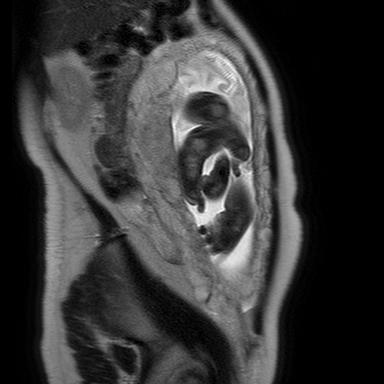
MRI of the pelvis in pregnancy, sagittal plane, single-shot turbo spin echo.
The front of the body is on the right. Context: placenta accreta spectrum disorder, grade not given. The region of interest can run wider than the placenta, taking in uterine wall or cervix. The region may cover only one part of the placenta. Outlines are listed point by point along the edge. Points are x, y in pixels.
Position of the region of interest for placenta accreta: outline 192,42 157,45 143,61 129,93 127,126 137,171 160,223 180,256 208,278 209,261 179,191 170,106 160,99 175,74 176,62 201,46.
The region fills about 6% of the picture.